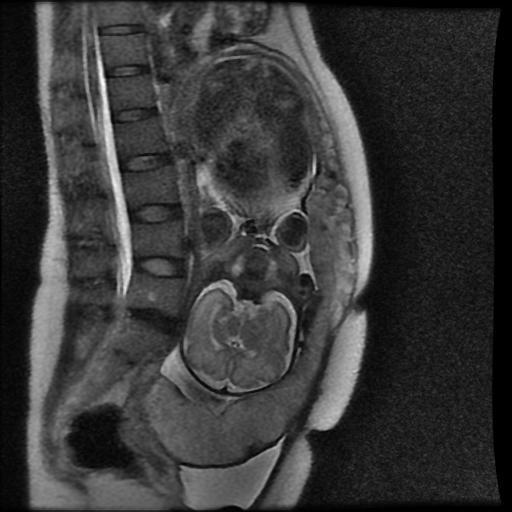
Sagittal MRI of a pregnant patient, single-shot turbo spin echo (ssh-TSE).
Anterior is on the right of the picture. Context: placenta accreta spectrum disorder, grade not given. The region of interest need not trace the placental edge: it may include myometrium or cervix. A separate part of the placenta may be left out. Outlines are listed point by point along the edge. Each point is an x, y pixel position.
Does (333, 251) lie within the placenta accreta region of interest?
Yes, it lies within the region.
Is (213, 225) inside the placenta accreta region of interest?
No, it lies outside the region.
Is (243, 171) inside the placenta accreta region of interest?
No, it lies outside the region.
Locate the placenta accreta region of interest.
Placenta accreta region of interest: outline 325,169 319,170 304,197 321,302 312,316 309,342 300,362 277,388 239,399 220,416 178,395 147,369 137,378 123,423 133,449 211,468 242,461 273,445 290,426 315,385 358,280 346,200 335,177.